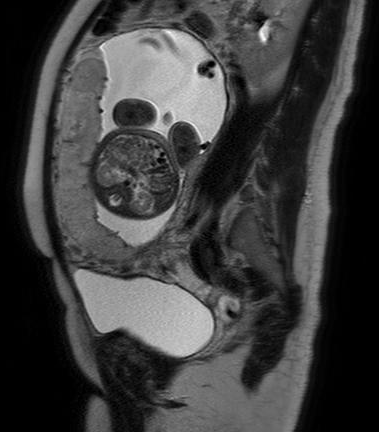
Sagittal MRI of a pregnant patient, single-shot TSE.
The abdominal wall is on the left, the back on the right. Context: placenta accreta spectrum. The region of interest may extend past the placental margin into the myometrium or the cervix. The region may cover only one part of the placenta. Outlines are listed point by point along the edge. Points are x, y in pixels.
- The placenta accreta region of interest fills about 8% of the picture.
- From top to bottom the region covers roughly 50% of the picture.
Placenta accreta region of interest: outline (88, 48) (98, 48) (105, 67) (105, 85) (99, 94) (100, 127) (89, 157) (87, 179) (95, 221) (135, 248) (152, 243) (172, 220) (184, 183) (203, 151) (194, 179) (186, 253) (176, 268) (146, 274) (82, 268) (69, 256) (59, 232) (51, 188) (57, 100) (66, 64).